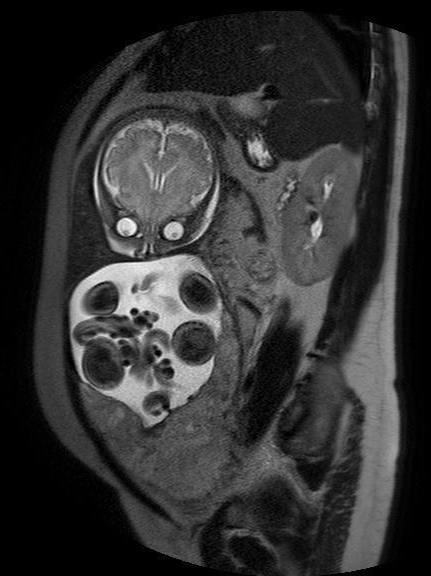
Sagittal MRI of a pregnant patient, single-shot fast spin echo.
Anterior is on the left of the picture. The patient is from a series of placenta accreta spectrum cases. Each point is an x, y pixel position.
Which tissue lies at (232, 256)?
Maternal bowel.
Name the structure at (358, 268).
Paraspinal muscle.
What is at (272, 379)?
Iliopsoas muscle.
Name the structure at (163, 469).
Placenta.
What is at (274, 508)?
Hip bone.